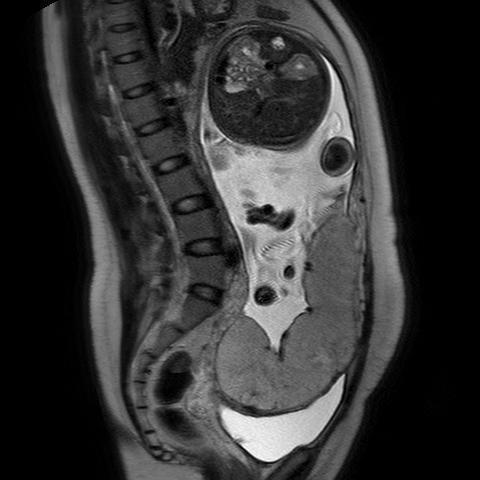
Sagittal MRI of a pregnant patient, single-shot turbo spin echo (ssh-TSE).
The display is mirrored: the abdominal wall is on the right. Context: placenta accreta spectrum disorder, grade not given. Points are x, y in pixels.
{"fetal trunk": "(243, 66) and (272, 121)", "amniotic fluid": "(303, 165) and (255, 169)", "maternal vertebral body": "(176, 185)", "placenta": "(254, 378)", "maternal bladder": "(269, 440)"}